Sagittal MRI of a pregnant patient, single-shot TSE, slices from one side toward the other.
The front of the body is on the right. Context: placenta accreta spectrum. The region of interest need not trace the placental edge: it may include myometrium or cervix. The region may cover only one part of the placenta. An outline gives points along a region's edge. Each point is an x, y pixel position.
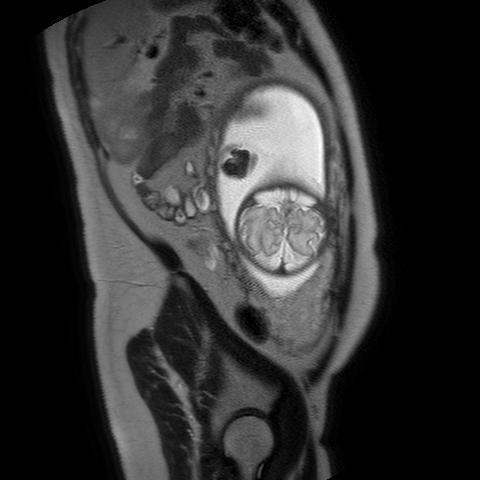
Image 1: region of interest for placenta accreta, outline 333,254 325,257 303,287 288,298 276,300 254,282 248,285 248,300 263,311 286,351 307,348 326,325 336,272.
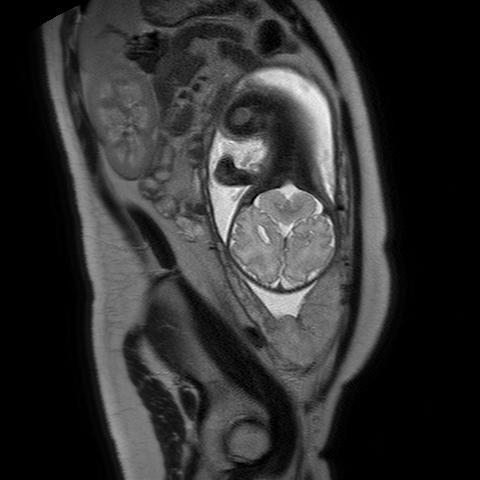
Image 2: region of interest, outline 345,249 339,249 332,267 306,298 296,319 285,316 279,320 262,314 267,340 288,368 301,368 311,362 342,321 349,274.
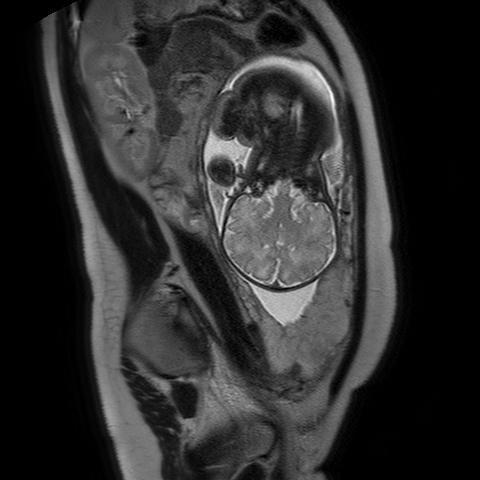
Image 3: region of interest, outline 345,237 337,260 319,281 313,300 297,324 281,327 252,297 243,298 260,330 277,383 303,385 323,373 353,323 355,263.
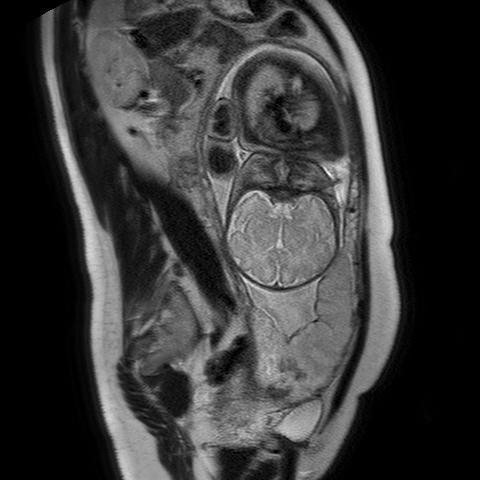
Image 4: region of interest, outline 346,250 317,287 319,318 291,340 250,304 248,326 256,342 252,381 260,396 301,403 324,390 341,363 359,306 358,263.
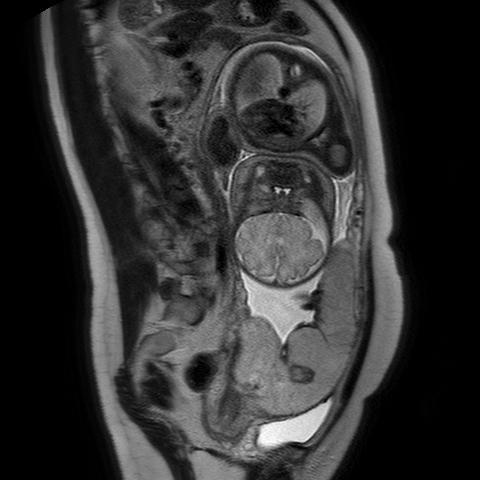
Image 5: region of interest, outline 345,240 334,248 326,271 319,319 292,330 286,359 262,317 231,324 207,398 207,424 218,437 238,439 255,421 300,412 335,386 362,316 362,254.
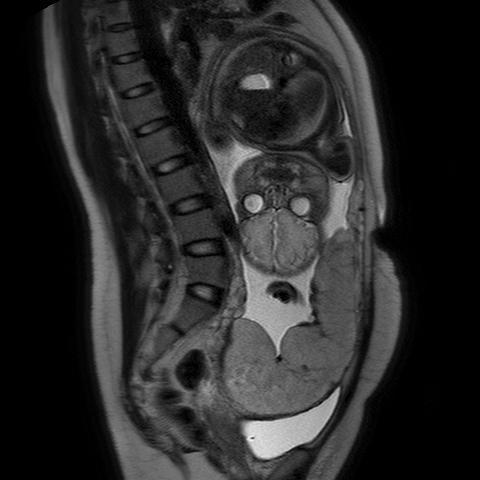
Image 6: region of interest, outline 343,228 316,271 318,323 292,329 278,358 254,322 238,318 220,324 202,386 204,410 283,417 314,404 343,375 361,335 365,305 364,242.
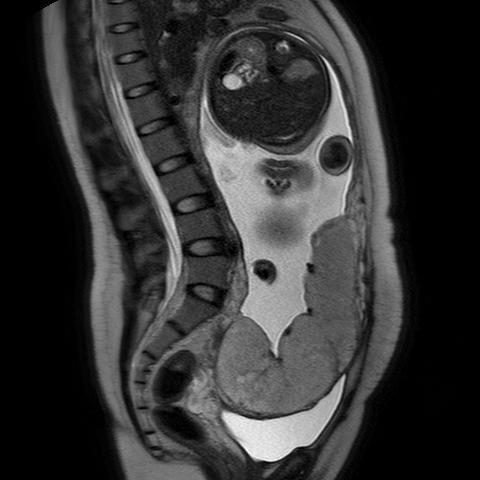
Image 7: region of interest, outline 356,216 334,218 314,235 315,269 305,294 312,314 300,315 283,334 279,358 270,353 261,328 240,314 223,314 213,325 204,368 209,391 226,409 252,417 306,409 348,366 364,337 370,306 366,232.
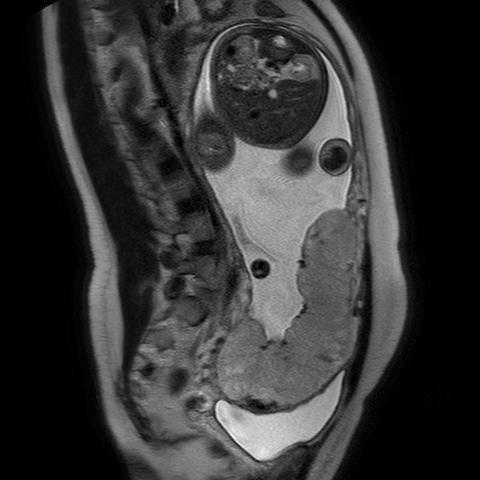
Image 8: region of interest, outline 347,207 321,215 306,234 297,276 306,307 279,345 266,344 246,314 247,269 240,277 229,310 197,353 200,373 217,395 257,412 286,408 321,389 352,353 363,303 365,226.
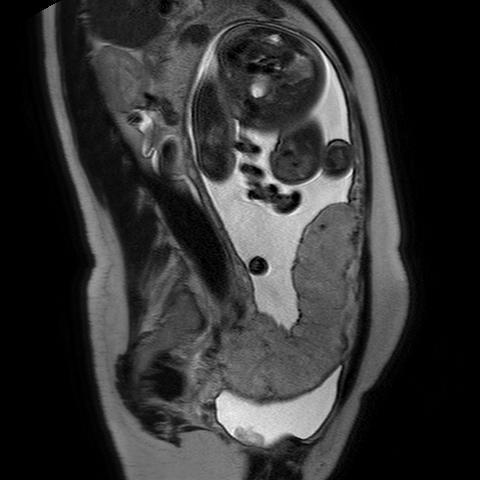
Image 9: region of interest, outline 347,204 327,207 305,232 295,273 302,320 292,336 273,319 257,314 250,280 233,253 220,327 219,362 228,384 239,395 285,399 310,390 320,384 349,347 363,273 364,230 359,213.
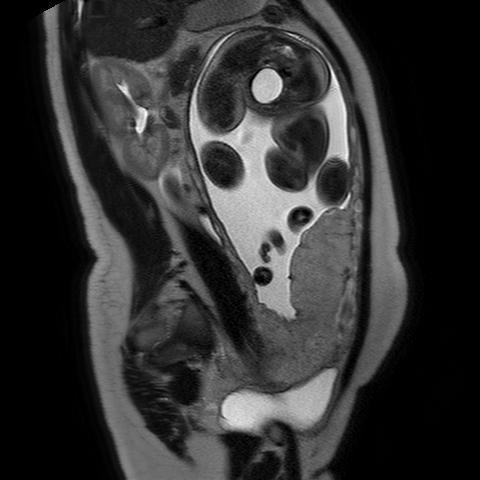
Image 10: region of interest, outline 337,207 327,210 305,231 292,257 292,292 299,310 295,320 288,322 263,309 249,276 235,259 235,269 262,333 258,367 261,385 284,389 306,382 334,363 346,347 355,325 364,227 354,215.
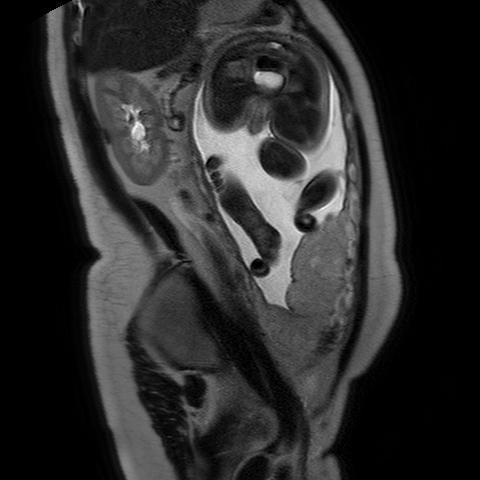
Image 11: region of interest, outline 343,212 303,241 294,265 295,283 287,299 292,311 267,303 249,278 254,311 269,349 280,365 292,372 304,371 327,357 339,342 351,312 357,245 352,225.
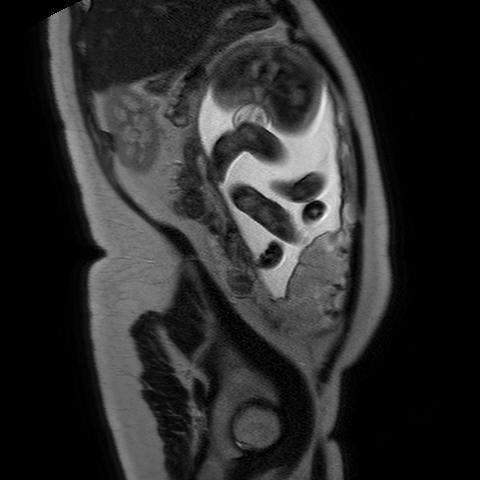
Image 12: region of interest, outline 352,229 314,239 284,297 272,300 257,283 257,316 279,335 298,340 336,328 348,292 355,245.